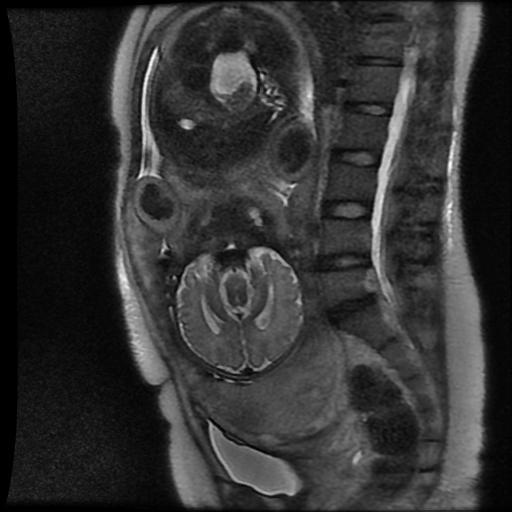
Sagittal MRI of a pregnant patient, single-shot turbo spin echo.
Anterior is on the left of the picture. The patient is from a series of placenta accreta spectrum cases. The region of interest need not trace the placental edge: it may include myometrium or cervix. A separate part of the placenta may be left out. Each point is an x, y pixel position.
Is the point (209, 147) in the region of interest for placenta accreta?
No, it lies outside the region.
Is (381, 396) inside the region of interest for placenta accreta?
No.
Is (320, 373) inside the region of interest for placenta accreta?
Yes, it is inside.